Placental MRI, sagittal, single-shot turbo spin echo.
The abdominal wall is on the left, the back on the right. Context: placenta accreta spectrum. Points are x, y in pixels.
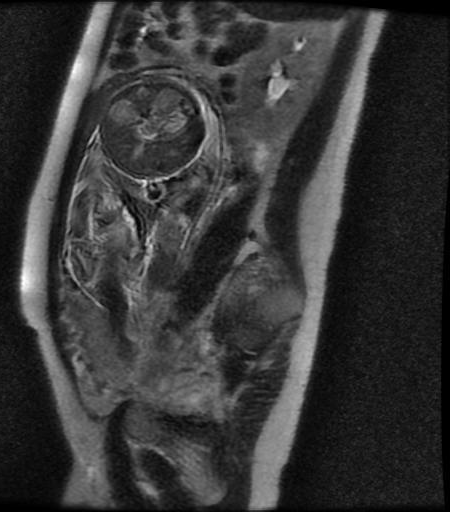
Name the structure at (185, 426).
Femoral head.
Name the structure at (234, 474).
Gluteal muscle.
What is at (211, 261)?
Iliopsoas muscle.
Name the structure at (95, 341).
Placenta.
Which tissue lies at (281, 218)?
Paraspinal muscle.